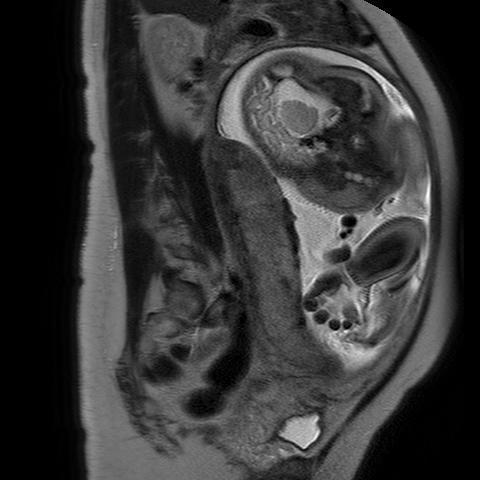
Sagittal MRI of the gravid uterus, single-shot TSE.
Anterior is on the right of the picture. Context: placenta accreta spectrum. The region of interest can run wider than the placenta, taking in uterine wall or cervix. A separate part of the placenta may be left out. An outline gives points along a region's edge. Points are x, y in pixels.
Placenta accreta region of interest: outline (219, 135) (207, 155) (270, 370) (332, 371) (325, 352) (299, 325) (293, 255) (271, 174) (256, 154).
From top to bottom the region covers roughly 50% of the picture. It is at most about 25% as thick as it is long.